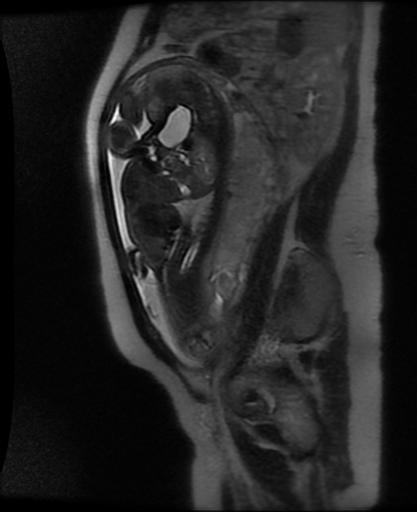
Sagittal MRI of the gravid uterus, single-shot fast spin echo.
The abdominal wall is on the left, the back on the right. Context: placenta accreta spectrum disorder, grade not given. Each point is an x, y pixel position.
{"maternal bowel": "(255, 58)", "maternal kidney": "(319, 136)", "placenta": "(246, 208)", "subcutaneous fat": "(348, 243) and (218, 458)", "gluteal muscle": "(329, 443)", "hip or thigh muscle": "(269, 468)"}